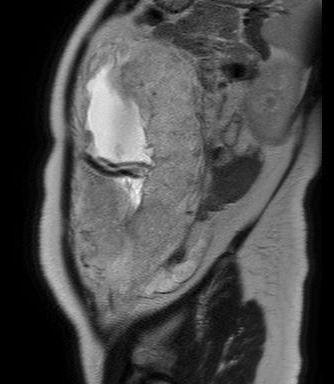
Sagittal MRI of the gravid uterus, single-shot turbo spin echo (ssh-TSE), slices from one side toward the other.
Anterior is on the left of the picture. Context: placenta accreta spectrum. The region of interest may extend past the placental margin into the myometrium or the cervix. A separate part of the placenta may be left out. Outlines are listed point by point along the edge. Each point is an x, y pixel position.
Image 1: placenta accreta region of interest, outline 142,37 185,51 201,76 206,172 196,217 175,253 153,273 138,299 114,298 106,297 78,270 69,220 70,167 117,184 127,200 128,215 141,204 154,150 146,137 140,102 125,96 108,75.
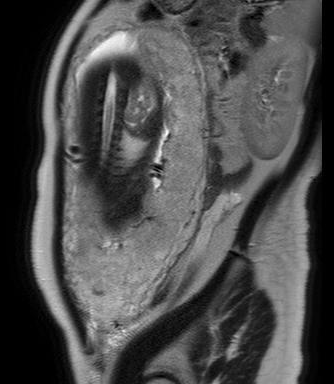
Image 2: region of interest, outline 147,25 175,30 196,58 206,101 206,160 198,218 175,264 139,318 115,331 91,321 67,286 61,177 63,162 76,167 93,193 102,232 115,235 137,219 146,197 163,181 167,89 145,61 139,36.
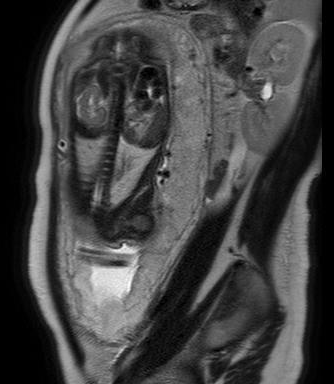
Image 3: region of interest, outline 151,15 167,16 187,27 203,51 211,88 209,158 195,226 134,333 119,341 138,260 160,233 166,216 164,184 178,127 171,45 152,29 121,25.
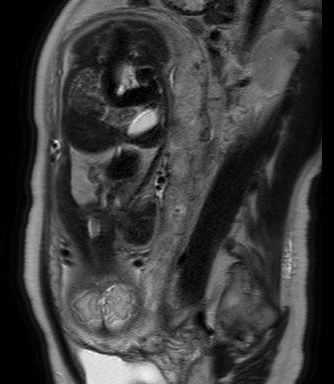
Image 4: region of interest, outline 166,11 186,28 202,56 205,121 187,215 167,280 159,330 135,341 128,334 140,317 144,294 142,272 155,249 168,185 178,48 174,31 162,16.
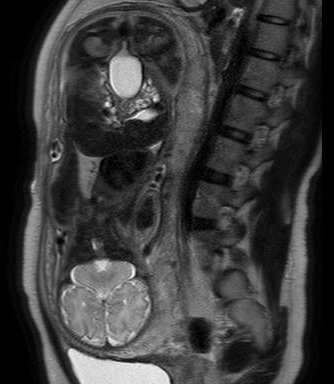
Image 5: region of interest, outline 163,12 182,14 194,27 204,47 206,92 203,114 178,202 176,222 185,287 186,336 190,354 204,359 205,368 204,376 193,381 163,365 114,358 141,340 156,316 157,293 150,259 164,232 167,159 178,132 178,103 187,70 187,52 182,39.
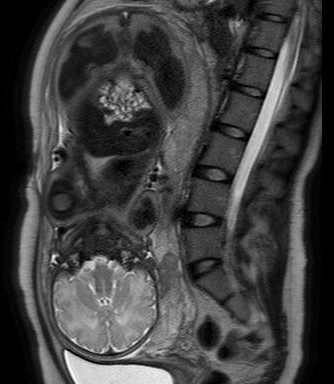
Image 6: region of interest, outline 162,15 174,15 193,31 204,54 209,85 204,125 183,179 175,225 183,275 195,305 192,337 207,360 207,376 200,382 174,364 137,357 160,317 163,292 155,240 164,190 171,183 164,147 186,106 190,82 183,48.
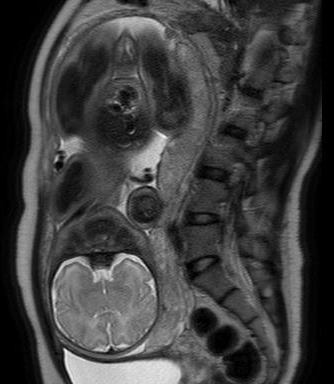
Image 7: region of interest, outline 182,39 192,41 207,61 215,98 209,136 185,199 174,221 165,228 194,303 182,326 180,338 164,350 148,353 144,347 161,321 164,303 153,237 165,203 158,189 159,166 166,145 181,135 194,118 192,97 177,56.
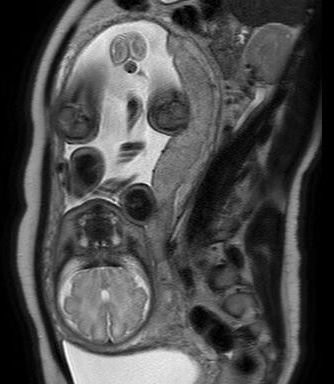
Image 8: region of interest, outline 182,31 200,49 210,66 221,102 214,142 167,244 185,304 182,325 143,346 145,333 155,313 157,291 155,254 149,234 160,207 153,188 153,172 171,139 185,130 189,114 186,86 175,58 168,50 169,34.
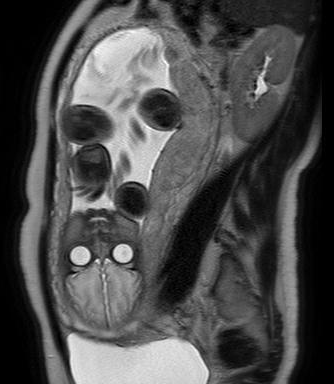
Image 9: region of interest, outline 174,35 186,40 205,67 215,88 217,121 212,152 168,237 158,275 156,305 142,324 146,287 142,227 149,210 153,169 185,115 165,56 166,41.
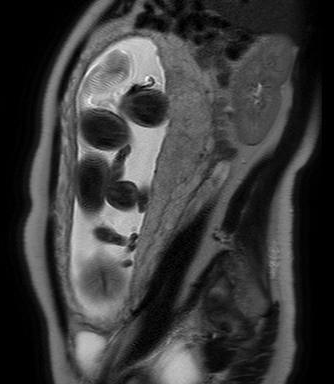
Image 10: region of interest, outline 164,35 175,35 210,83 214,163 173,228 138,306 128,308 153,174 171,126 165,66 152,37.
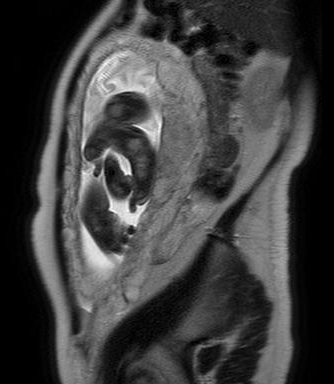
Image 11: region of interest, outline 141,42 176,45 190,61 204,93 206,126 196,171 173,223 153,256 125,278 124,261 154,191 163,106 173,99 158,74 157,62 132,46.